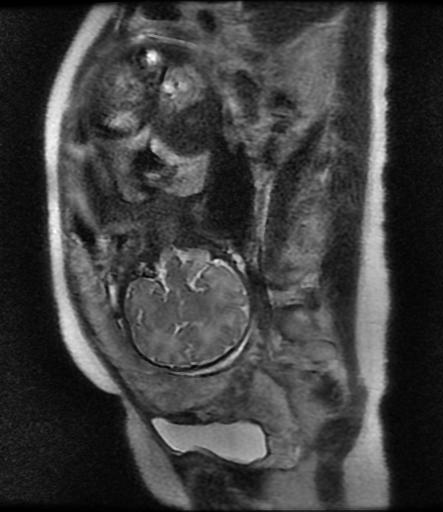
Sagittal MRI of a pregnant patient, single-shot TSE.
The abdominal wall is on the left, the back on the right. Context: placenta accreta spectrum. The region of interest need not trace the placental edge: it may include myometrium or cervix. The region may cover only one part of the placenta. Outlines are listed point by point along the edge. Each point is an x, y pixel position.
{"region of interest for placenta accreta": "outline (69, 235) (88, 253) (121, 343) (148, 367) (208, 377) (236, 362) (255, 327) (259, 328) (262, 347) (258, 366) (286, 388) (290, 425) (263, 430) (259, 424) (242, 420) (173, 421) (136, 398) (80, 314) (67, 250)"}
The region takes up about 5% of the picture's area.